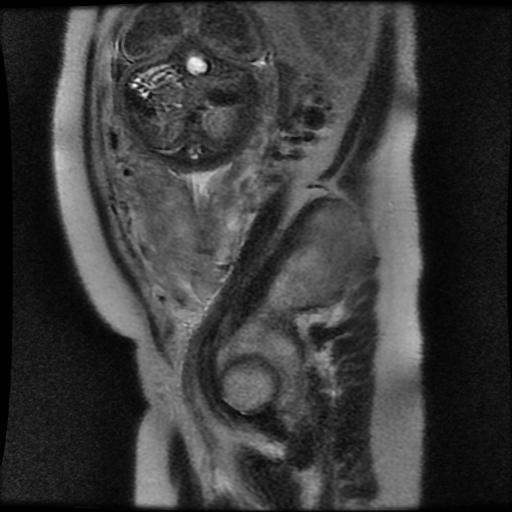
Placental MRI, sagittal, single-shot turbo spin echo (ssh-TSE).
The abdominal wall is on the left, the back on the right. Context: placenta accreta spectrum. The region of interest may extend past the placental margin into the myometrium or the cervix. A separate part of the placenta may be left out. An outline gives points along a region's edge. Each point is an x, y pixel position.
The placental region of interest spans about 35% of the picture's height. It fills about 5% of the picture.
{"placental region of interest": "outline 265,139 270,141 241,244 203,305 186,307 158,287 122,232 114,201 136,176 153,170 182,180 202,217 199,197 209,196 212,178"}